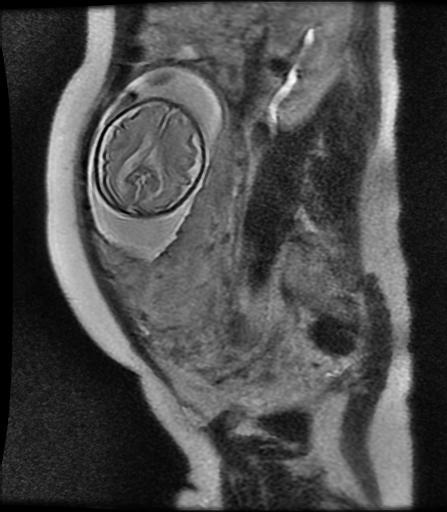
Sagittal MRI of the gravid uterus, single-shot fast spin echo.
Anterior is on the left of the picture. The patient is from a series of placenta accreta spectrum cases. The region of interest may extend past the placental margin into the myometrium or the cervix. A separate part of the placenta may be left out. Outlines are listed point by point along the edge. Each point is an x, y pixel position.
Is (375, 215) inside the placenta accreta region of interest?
No.
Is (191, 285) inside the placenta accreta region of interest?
Yes.
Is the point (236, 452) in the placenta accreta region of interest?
No, it lies outside the region.
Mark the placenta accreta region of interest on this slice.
Placenta accreta region of interest: outline (229, 106) (241, 177) (232, 242) (233, 334) (208, 359) (169, 359) (143, 341) (99, 253) (97, 234) (135, 259) (166, 252) (196, 203).